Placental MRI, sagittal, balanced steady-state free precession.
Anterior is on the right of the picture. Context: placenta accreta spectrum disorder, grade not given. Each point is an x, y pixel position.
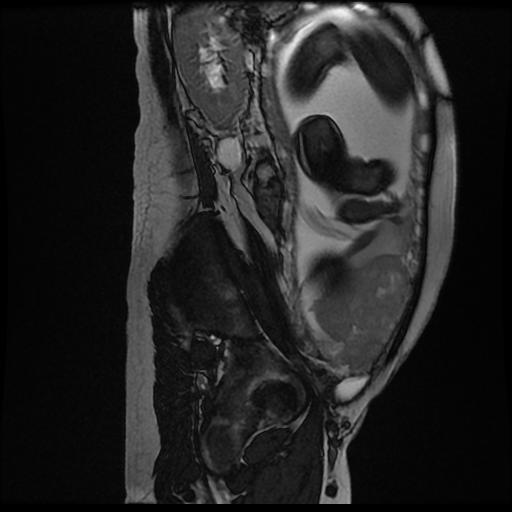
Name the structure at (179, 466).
Gluteal muscle.
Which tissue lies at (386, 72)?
Fetal limb.
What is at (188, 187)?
Paraspinal muscle.
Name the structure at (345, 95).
Amniotic fluid.
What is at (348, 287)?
Placenta.